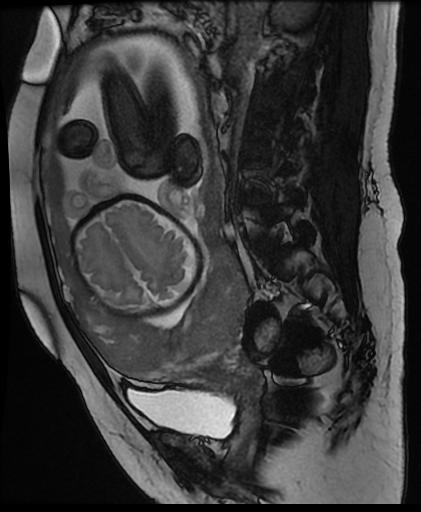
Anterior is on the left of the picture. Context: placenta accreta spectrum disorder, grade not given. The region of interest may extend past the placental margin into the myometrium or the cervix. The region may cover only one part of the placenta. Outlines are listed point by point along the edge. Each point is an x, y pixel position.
MRI of the pelvis in pregnancy, sagittal plane, BTFE (balanced gradient echo).
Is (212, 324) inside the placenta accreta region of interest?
Yes.
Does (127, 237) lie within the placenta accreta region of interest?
No.
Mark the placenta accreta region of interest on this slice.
Placenta accreta region of interest: outline 208,133 224,190 228,234 247,286 239,349 260,373 253,385 230,398 184,384 138,379 108,365 67,299 51,240 41,173 40,150 45,143 56,161 74,263 92,297 121,321 167,327 197,296 205,270 198,191.